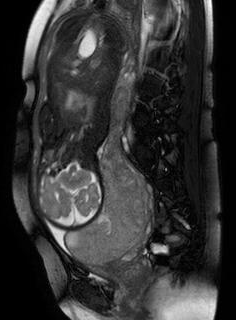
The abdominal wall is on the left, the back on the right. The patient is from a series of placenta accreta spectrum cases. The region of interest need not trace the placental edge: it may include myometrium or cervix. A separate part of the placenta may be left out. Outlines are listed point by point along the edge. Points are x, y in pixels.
Sagittal MRI of a pregnant patient, balanced SSFP.
From top to bottom the placental region of interest covers roughly 70% of the picture.
Placental region of interest: outline 132,61 135,81 120,130 120,144 149,183 154,205 151,234 139,256 150,258 152,273 140,287 128,287 117,274 80,260 65,243 67,232 86,232 105,212 107,191 101,153 109,136 113,94 124,66.